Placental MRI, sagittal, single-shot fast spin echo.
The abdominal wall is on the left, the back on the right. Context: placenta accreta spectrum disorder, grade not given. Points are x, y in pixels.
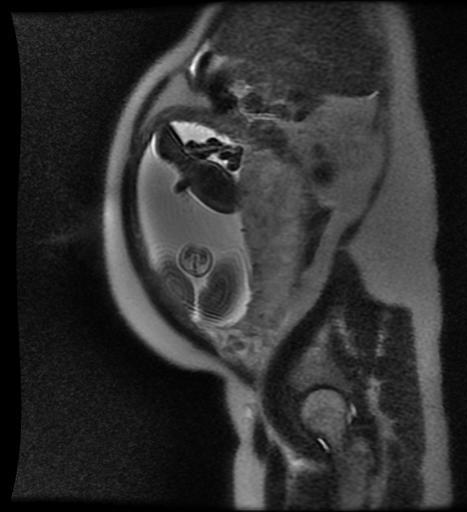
Position of the maternal liver: (257, 37) and (322, 67).
Position of the maternal bowel: (272, 89).
Position of the placenta: (281, 153) and (261, 222).
Position of the gluteal muscle: (343, 289).